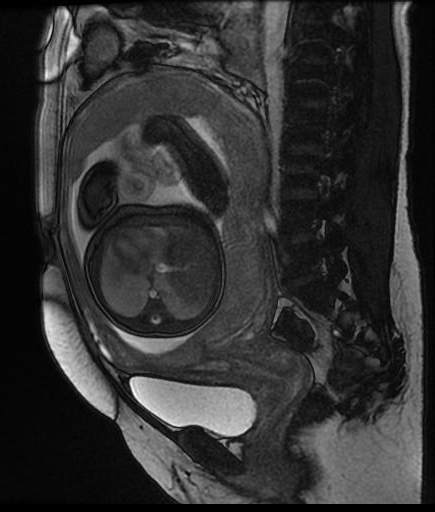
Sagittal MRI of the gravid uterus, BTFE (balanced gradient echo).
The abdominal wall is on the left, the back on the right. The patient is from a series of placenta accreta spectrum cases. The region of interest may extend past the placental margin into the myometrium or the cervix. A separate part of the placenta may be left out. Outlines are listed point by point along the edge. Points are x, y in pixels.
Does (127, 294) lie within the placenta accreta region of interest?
No.
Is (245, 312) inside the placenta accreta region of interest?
Yes, it is inside.
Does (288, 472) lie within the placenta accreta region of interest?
No, it lies outside the region.
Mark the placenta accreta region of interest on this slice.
Placenta accreta region of interest: outline 152,64 177,66 206,76 227,90 262,126 269,161 263,226 276,281 268,331 272,339 281,340 303,356 311,375 294,400 246,386 202,384 147,372 138,365 188,342 214,316 225,293 231,172 226,140 213,124 200,115 143,118 91,150 64,189 57,177 62,142 88,97 114,78 142,72.